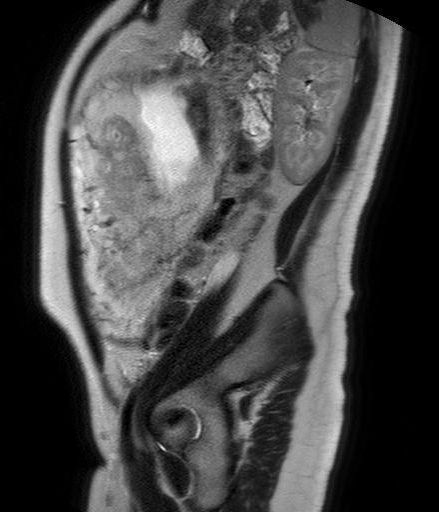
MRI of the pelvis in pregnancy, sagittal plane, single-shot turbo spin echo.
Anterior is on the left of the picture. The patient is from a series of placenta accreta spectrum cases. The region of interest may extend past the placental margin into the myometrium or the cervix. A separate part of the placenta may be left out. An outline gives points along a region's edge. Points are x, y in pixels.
Placenta accreta region of interest: outline 108,111 129,112 151,182 165,194 183,187 196,161 210,169 223,147 211,215 176,266 140,342 110,337 89,308 75,242 68,146 92,117.
Measurements: The region spans about 45% of the picture's height.